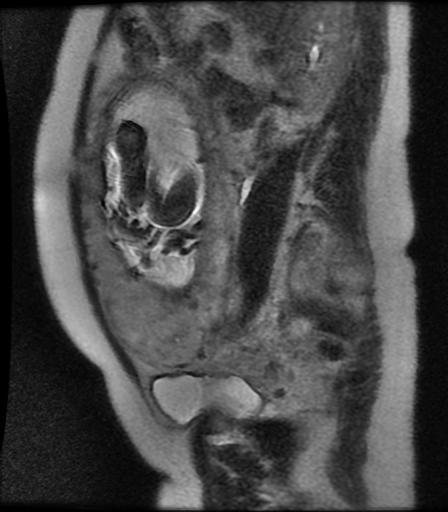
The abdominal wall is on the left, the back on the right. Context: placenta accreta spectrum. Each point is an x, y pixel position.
Placental MRI, sagittal, single-shot turbo spin echo.
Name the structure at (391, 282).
Subcutaneous fat.
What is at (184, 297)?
Placenta.
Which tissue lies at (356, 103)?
Paraspinal muscle.
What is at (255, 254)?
Iliopsoas muscle.